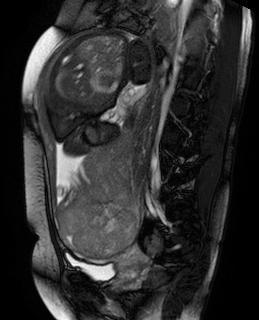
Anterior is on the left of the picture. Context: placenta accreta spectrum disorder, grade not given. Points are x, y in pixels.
Sagittal MRI of a pregnant patient, balanced turbo field echo.
Position of the fetal limb: (75, 125).
Position of the amniotic fluid: (67, 169).
Position of the placenta: (95, 238).
Position of the pubic bone: (80, 286).